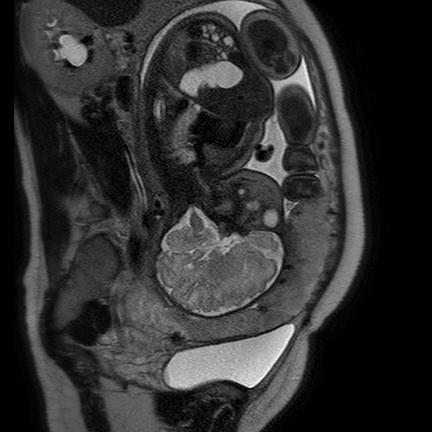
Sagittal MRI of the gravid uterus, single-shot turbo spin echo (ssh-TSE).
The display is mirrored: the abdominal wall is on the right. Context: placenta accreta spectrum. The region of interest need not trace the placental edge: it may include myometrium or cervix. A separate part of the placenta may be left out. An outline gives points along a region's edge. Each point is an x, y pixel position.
Measurements: From top to bottom the region of interest for placenta accreta covers roughly 35% of the picture.
Position of the region of interest for placenta accreta: outline (330, 189) (292, 214) (287, 276) (262, 308) (197, 321) (160, 296) (144, 273) (125, 299) (131, 327) (149, 341) (177, 346) (252, 336) (284, 324) (318, 294) (335, 263) (343, 224).